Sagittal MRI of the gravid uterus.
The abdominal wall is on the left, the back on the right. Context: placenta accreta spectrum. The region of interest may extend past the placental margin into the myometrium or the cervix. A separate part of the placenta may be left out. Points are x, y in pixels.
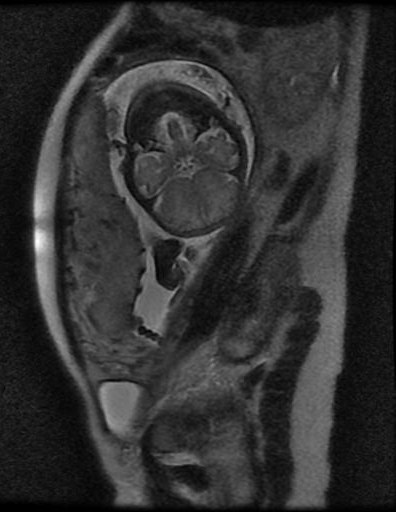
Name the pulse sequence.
Single-shot TSE.
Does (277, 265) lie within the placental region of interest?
No, it lies outside the region.
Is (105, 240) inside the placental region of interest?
Yes, it is inside.
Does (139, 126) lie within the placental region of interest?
No, it lies outside the region.